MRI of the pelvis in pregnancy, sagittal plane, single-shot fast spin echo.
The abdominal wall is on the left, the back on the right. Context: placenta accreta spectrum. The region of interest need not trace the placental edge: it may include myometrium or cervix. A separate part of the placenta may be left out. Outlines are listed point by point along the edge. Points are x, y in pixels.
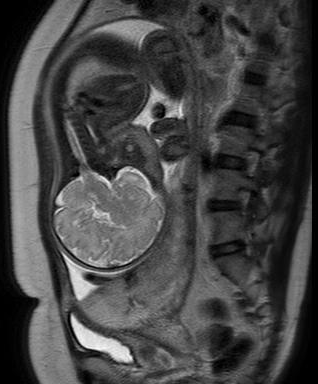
Position of the region of interest for placenta accreta: outline (189, 153) (193, 234) (190, 283) (180, 321) (194, 342) (194, 355) (172, 368) (151, 368) (132, 343) (93, 329) (80, 316) (76, 302) (93, 298) (144, 266) (160, 249) (175, 215) (171, 194).
The region spans about 55% of the picture's height.